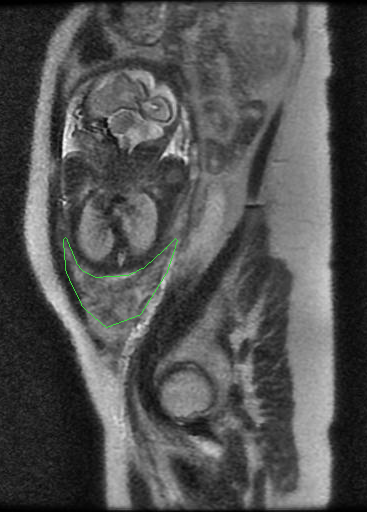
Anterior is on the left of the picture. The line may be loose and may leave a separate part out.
Sagittal MRI of the gravid uterus, single-shot TSE, with an outline drawn in.
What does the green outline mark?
The region of interest for placenta accreta. It fills about 2% of the picture.